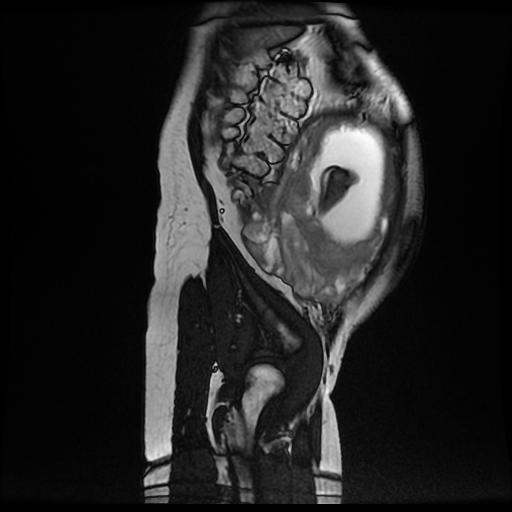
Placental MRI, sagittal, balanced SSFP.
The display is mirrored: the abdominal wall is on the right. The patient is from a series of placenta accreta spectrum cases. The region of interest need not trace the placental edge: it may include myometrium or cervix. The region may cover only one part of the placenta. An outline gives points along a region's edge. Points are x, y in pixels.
Placenta accreta region of interest: outline (321, 116) (307, 125) (278, 180) (276, 209) (291, 285) (302, 297) (323, 306) (359, 286) (384, 231) (351, 245) (336, 245) (318, 236) (306, 196) (307, 167) (322, 133) (338, 123).
Measurements: The region fills about 3% of the picture. At its thickest the region measures about 30% of its long extent.